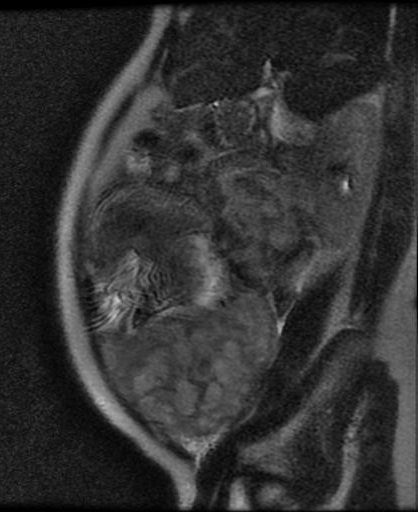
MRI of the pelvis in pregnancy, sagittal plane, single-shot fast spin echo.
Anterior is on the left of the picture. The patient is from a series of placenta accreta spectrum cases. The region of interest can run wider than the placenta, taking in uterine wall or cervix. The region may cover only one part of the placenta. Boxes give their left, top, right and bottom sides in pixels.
Position of the placental region of interest: box left=100, top=291, right=280, bottom=436.
The region fills about 8% of the picture.